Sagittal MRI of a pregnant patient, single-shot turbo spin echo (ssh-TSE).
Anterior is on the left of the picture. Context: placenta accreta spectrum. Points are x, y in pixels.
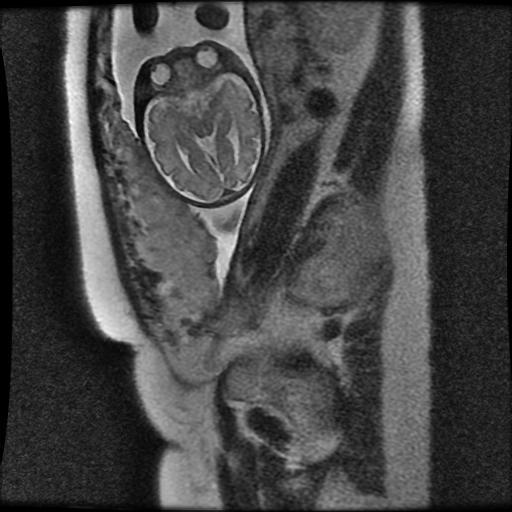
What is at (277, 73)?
Maternal bowel.
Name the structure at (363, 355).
Gluteal muscle.
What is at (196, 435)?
Subcutaneous fat.
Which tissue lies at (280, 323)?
Hip bone.
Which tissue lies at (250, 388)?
Femoral head.